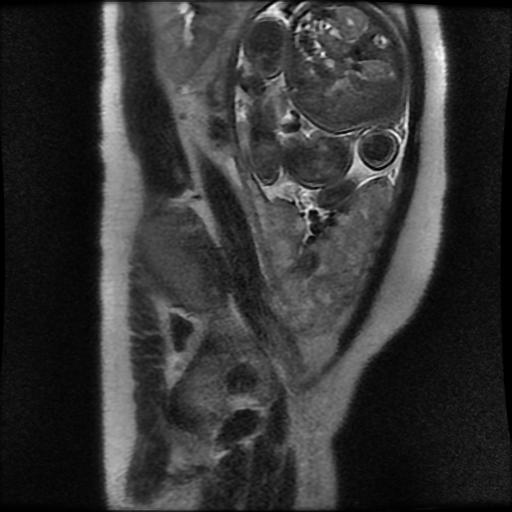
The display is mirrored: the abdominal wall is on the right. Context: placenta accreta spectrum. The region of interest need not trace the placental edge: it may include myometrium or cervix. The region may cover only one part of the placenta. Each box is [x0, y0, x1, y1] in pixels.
Placental MRI, sagittal, single-shot TSE.
Placental region of interest: box [254, 176, 391, 333].
The region takes up about 5% of the picture's area.